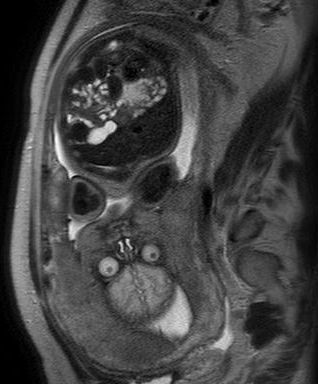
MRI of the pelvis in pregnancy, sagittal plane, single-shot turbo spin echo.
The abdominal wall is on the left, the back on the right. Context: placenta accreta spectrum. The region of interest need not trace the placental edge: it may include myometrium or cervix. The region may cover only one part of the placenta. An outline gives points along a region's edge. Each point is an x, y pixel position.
Placenta accreta region of interest: outline (193, 180) (199, 180) (200, 236) (224, 291) (225, 316) (216, 338) (200, 342) (174, 361) (144, 370) (123, 372) (98, 364) (72, 343) (53, 311) (51, 260) (57, 246) (65, 235) (81, 268) (98, 284) (106, 304) (125, 327) (179, 345) (189, 335) (194, 312) (162, 216) (166, 203).
Measurements: The region spans about 50% of the picture's height. It takes up about 11% of the picture's area.